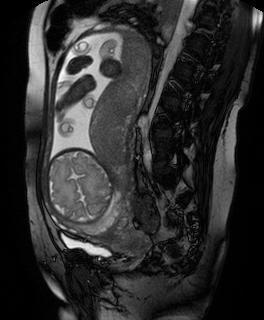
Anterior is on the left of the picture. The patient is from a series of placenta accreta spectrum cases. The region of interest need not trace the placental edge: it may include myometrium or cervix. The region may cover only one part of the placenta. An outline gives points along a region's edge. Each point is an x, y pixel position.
Sagittal MRI of a pregnant patient, BTFE (balanced gradient echo).
- From top to bottom the placental region of interest covers roughly 60% of the picture.
Position of the placental region of interest: outline 126,23 143,35 151,49 146,98 136,114 134,126 132,176 128,191 130,207 122,200 112,175 93,145 89,129 92,114 103,93 124,76 124,34 121,28.